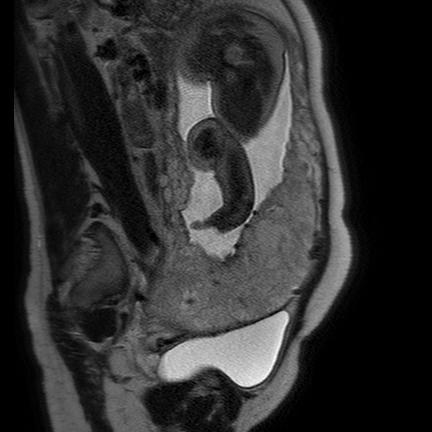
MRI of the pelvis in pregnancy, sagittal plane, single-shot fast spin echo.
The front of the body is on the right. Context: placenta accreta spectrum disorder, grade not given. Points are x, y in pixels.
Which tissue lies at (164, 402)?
Pubic bone.
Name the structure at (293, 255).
Placenta.
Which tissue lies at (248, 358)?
Maternal bladder.
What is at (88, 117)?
Iliopsoas muscle.
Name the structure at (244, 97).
Fetal trunk.